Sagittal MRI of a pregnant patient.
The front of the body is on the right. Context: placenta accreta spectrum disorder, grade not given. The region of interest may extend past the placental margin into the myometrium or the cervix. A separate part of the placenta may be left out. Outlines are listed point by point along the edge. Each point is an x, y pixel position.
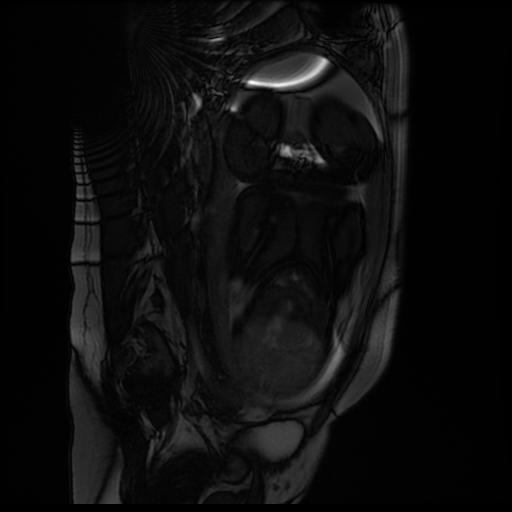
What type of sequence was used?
Balanced turbo field echo.
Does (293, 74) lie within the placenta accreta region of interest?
No.
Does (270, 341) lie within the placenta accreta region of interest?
No, it lies outside the region.
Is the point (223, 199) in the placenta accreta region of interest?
Yes.
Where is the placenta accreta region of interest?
Placenta accreta region of interest: outline 224,118 221,118 214,131 216,181 210,218 207,279 216,360 233,387 236,383 229,356 224,279 226,228 233,203 233,189 222,162 220,138.